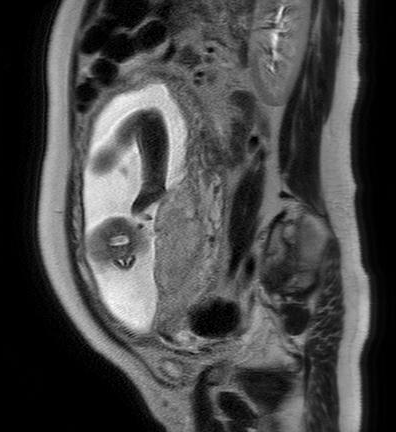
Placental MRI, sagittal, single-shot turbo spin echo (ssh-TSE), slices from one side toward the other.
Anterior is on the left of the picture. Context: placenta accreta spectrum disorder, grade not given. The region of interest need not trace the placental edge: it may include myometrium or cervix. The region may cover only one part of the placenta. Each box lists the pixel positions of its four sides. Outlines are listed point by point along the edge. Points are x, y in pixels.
Image 1: region of interest for placenta accreta, box left=155, top=175, right=221, bottom=330.
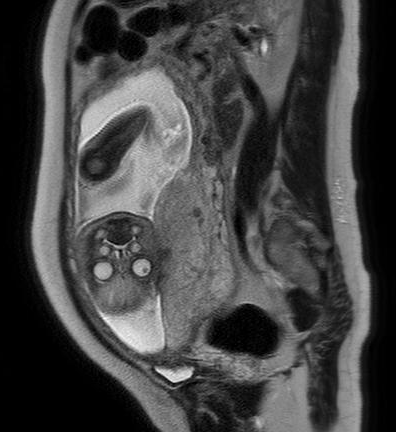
Image 2: region of interest, box left=157, top=166, right=233, bottom=351.
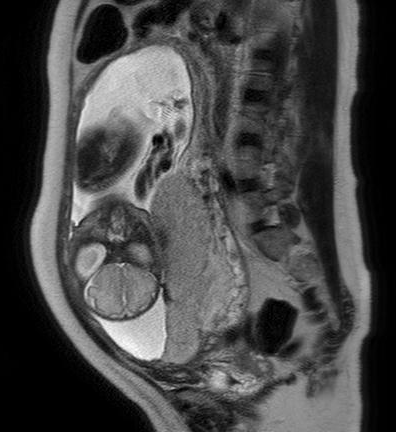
Image 3: region of interest, box left=155, top=152, right=246, bottom=369.
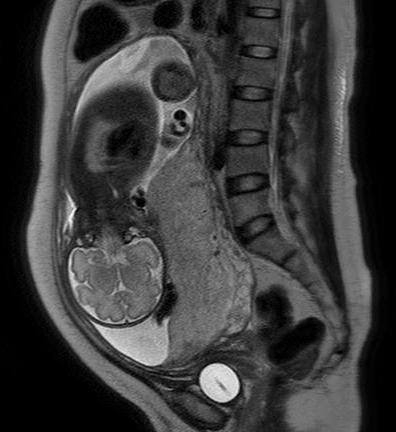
Image 4: region of interest, outline (203, 135) (227, 230) (243, 248) (255, 283) (243, 326) (213, 349) (249, 337) (272, 365) (254, 377) (220, 361) (191, 375) (160, 374) (171, 352) (169, 322) (181, 298) (151, 213) (149, 190) (156, 174) (186, 143).
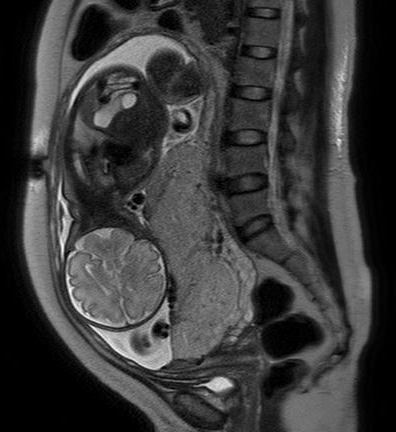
Image 5: region of interest, box left=146, top=138, right=261, bottom=379.
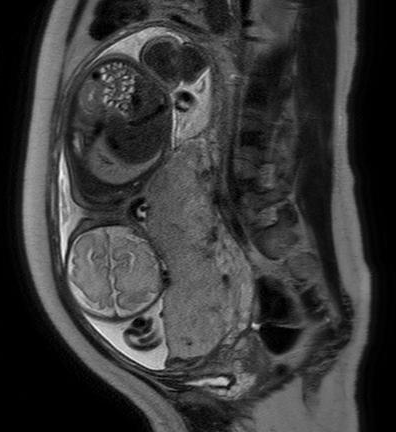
Image 6: region of interest, box left=149, top=131, right=251, bottom=376.
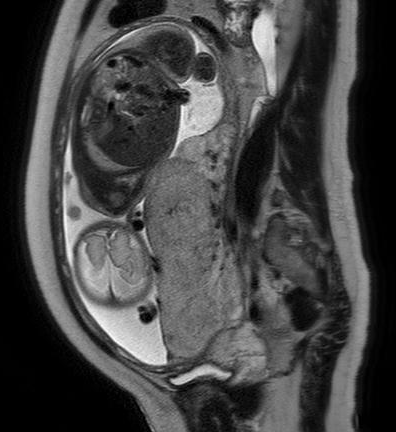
Image 7: region of interest, box left=143, top=127, right=247, bottom=372.
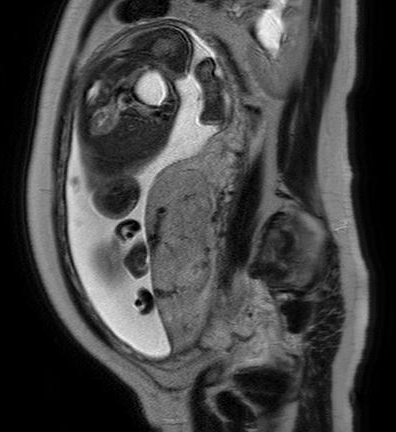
Image 8: region of interest, box left=146, top=155, right=242, bottom=356.
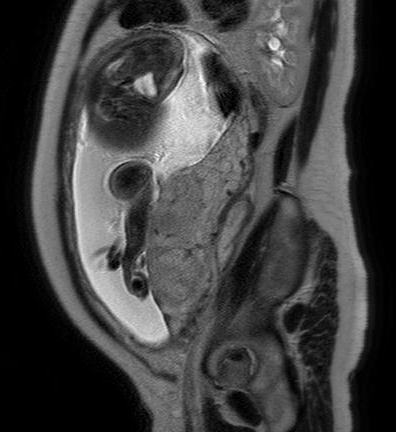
Image 9: region of interest, outline (192, 167) (213, 167) (240, 179) (222, 207) (213, 238) (215, 273) (207, 303) (192, 327) (172, 343) (152, 292) (148, 252) (160, 190) (171, 174).